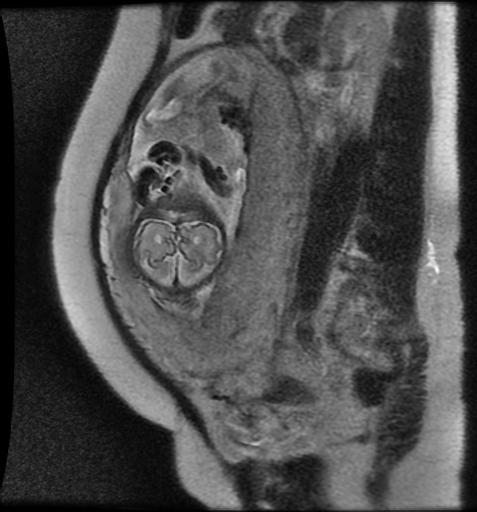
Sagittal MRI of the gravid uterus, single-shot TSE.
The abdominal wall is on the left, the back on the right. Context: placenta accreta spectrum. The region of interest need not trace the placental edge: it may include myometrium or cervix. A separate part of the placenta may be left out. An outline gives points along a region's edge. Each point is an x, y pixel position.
Placenta accreta region of interest: outline (264, 61) (290, 86) (306, 154) (303, 218) (270, 381) (256, 395) (227, 395) (213, 389) (207, 376) (159, 364) (133, 332) (106, 280) (99, 227) (118, 165) (132, 195) (130, 254) (141, 290) (180, 320) (200, 314) (239, 231).
The region fills about 11% of the picture. From top to bottom the region covers roughly 65% of the picture.